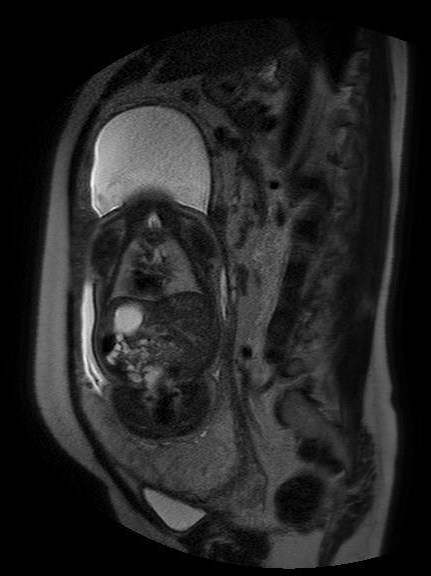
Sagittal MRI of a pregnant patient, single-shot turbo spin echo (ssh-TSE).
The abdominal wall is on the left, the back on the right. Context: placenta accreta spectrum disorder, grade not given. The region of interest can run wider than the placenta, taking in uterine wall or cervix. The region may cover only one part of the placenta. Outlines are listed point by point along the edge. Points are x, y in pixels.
- The region of interest for placenta accreta spans about 25% of the picture's height.
Position of the region of interest for placenta accreta: outline 227,362 230,391 243,417 255,468 255,482 227,502 175,498 147,486 125,471 100,442 83,410 83,381 130,443 148,450 187,444 210,424.